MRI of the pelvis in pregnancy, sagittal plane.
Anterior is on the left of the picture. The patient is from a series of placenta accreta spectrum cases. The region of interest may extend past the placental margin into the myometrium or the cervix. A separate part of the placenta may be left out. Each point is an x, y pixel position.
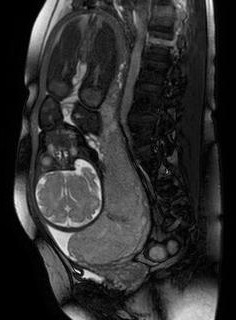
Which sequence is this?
Balanced steady-state free precession.
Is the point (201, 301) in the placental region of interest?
No, it lies outside the region.
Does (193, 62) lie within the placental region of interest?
No, it is outside.
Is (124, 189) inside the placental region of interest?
Yes.